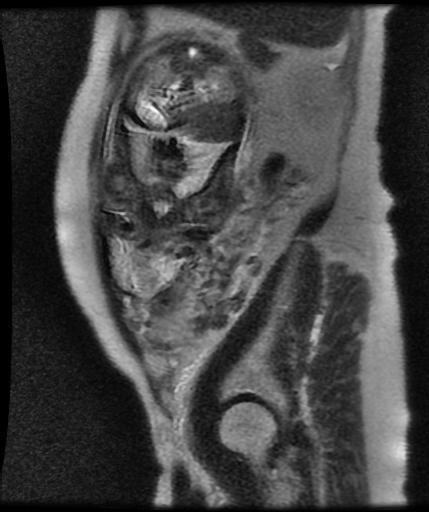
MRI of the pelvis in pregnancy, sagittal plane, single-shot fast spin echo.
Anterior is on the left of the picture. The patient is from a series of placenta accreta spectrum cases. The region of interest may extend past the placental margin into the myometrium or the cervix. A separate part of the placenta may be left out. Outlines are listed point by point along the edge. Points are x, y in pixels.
Placental region of interest: outline 246,210 256,217 217,297 203,337 165,344 140,335 141,314 150,299 208,249 231,220.
The region fills about 3% of the picture. It spans about 25% of the picture's height.